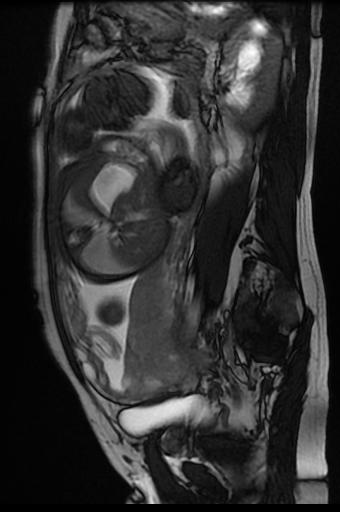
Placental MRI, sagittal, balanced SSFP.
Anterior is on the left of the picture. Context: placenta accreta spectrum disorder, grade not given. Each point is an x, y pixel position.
Position of the maternal kidney: (240, 92).
Position of the paraspinal muscle: (284, 130) and (279, 252).
Position of the iliopsoas muscle: (218, 226).
Position of the placenta: (147, 298).
Position of the hip bone: (257, 330).
Position of the gluteal muscle: (281, 445).